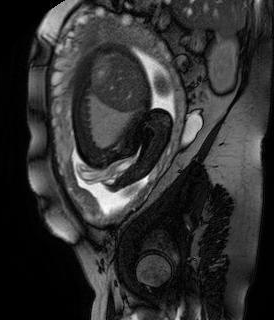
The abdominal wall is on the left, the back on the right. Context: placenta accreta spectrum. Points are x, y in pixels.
Placental MRI, sagittal, BTFE (balanced gradient echo).
Fetal trunk: (125, 60) and (106, 122).
Gluteal muscle: (231, 175) and (221, 207).
Placenta: (90, 202).
Hip bone: (146, 227).
Femoral head: (147, 268).